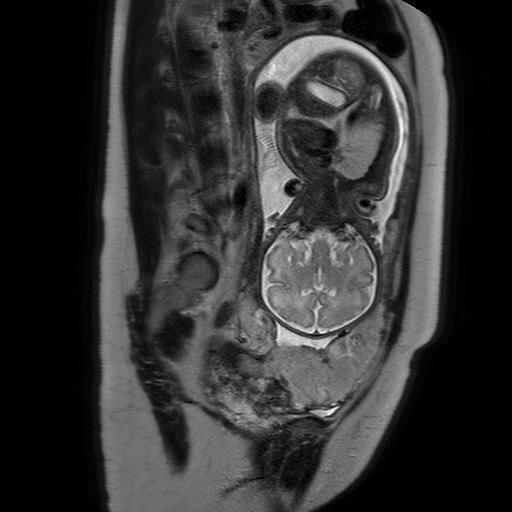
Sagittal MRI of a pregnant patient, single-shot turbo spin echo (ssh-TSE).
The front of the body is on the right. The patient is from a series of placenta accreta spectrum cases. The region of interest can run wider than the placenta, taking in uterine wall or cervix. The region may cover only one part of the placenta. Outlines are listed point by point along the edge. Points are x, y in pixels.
The placental region of interest takes up about 5% of the picture's area.
Position of the placental region of interest: outline 259,218 253,228 241,304 206,350 208,395 252,413 334,404 355,387 381,337 397,240 395,220 387,230 378,295 370,312 315,354 307,348 283,349 273,341 272,320 257,298.